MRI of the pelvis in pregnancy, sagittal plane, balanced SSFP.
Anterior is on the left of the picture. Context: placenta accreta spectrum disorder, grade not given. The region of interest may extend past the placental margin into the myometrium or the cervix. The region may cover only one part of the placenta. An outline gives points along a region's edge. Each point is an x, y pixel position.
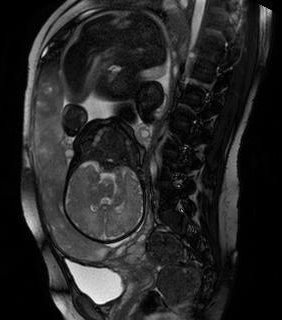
The region of interest for placenta accreta fills about 6% of the picture. It is at most about 15% as thick as it is long.
{"region of interest for placenta accreta": "outline 38,72 54,75 62,93 60,122 63,132 58,143 64,157 64,168 56,202 58,211 79,236 112,251 105,260 97,264 82,264 63,254 55,245 42,213 30,147 32,94 34,78"}